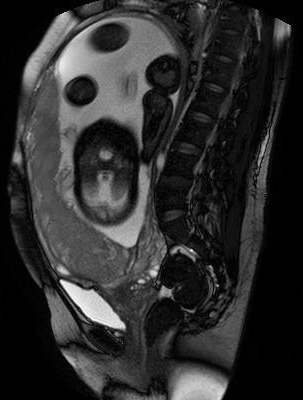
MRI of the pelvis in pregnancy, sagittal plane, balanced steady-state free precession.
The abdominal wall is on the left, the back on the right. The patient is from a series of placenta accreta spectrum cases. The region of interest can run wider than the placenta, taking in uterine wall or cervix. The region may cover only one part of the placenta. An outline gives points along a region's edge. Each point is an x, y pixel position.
Position of the region of interest for placenta accreta: outline 50,67 58,139 53,182 61,201 85,225 124,248 134,248 150,228 163,237 165,257 152,287 155,295 141,311 126,313 110,303 103,289 61,277 42,245 29,192 24,131 34,85.
- The region fills about 10% of the picture.
- At its thickest the region measures about 20% of its long extent.